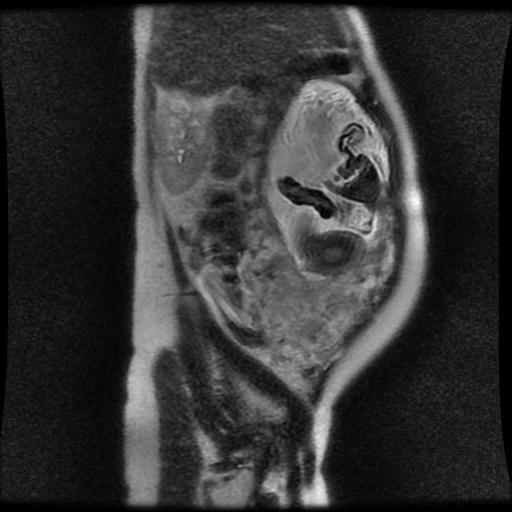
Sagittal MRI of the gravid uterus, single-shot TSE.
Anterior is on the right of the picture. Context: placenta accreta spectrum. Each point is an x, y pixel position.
Maternal liver: (263, 36) and (199, 83).
Maternal kidney: (184, 170).
Fetal limb: (365, 189).
Placenta: (271, 271) and (314, 328).
Subcutaneous fat: (146, 471).